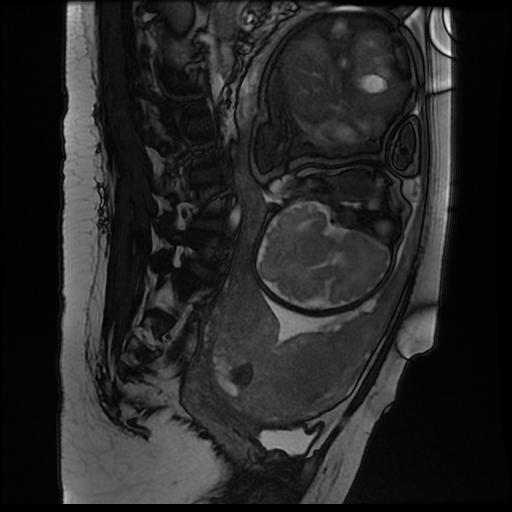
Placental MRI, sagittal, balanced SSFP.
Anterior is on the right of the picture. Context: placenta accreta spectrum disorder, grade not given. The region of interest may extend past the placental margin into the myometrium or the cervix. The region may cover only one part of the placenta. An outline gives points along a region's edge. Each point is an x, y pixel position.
Position of the placental region of interest: outline 240,145 237,188 243,225 224,283 200,323 194,352 184,369 181,397 184,405 209,420 269,428 322,415 351,390 382,339 415,262 424,198 400,270 376,308 336,335 301,335 278,345 277,321 261,298 248,265 266,202 248,172.
The region takes up about 8% of the picture's area. From top to bottom the region covers roughly 55% of the picture.